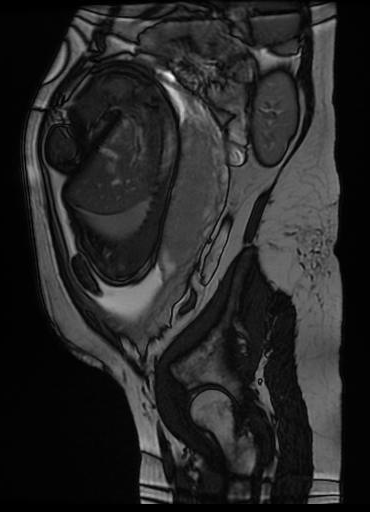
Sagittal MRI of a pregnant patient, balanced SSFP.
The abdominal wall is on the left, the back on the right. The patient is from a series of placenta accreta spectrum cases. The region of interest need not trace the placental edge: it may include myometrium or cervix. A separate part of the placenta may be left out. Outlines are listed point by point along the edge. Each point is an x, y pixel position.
Measurements: The placental region of interest takes up about 4% of the picture's area.
Position of the placental region of interest: outline 194,105 209,114 219,131 227,192 181,298 173,299 164,283 160,258 180,166 184,122.